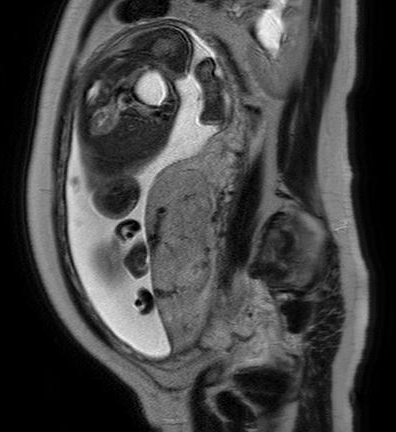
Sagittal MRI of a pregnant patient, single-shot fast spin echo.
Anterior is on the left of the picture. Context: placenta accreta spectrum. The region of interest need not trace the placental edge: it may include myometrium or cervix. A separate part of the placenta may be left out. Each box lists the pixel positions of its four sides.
The region of interest for placenta accreta spans about 45% of the picture's height.
{"region of interest for placenta accreta": "box left=146, top=155, right=242, bottom=356"}